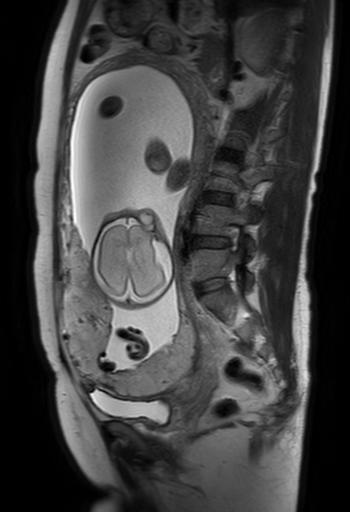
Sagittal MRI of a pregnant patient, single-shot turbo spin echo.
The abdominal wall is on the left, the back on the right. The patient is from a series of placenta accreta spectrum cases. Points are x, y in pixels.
Amniotic fluid: (165, 112), (110, 143) and (147, 191).
Paraspinal muscle: (292, 151).
Maternal vertebral body: (232, 152).
Fetal brain: (140, 258).
Pubic bone: (135, 457).